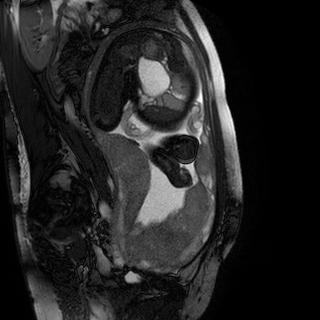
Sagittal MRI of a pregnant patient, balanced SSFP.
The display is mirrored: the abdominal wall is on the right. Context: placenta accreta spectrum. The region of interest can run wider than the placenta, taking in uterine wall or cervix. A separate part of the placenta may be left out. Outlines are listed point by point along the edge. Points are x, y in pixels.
Region of interest for placenta accreta: outline 206,130 195,162 199,180 186,195 186,206 176,216 171,213 165,224 149,224 145,229 133,219 147,189 147,164 142,153 128,140 98,133 116,192 112,245 117,264 152,274 177,273 204,246 213,229 218,173 215,148.
From top to bottom the region covers roughly 45% of the picture.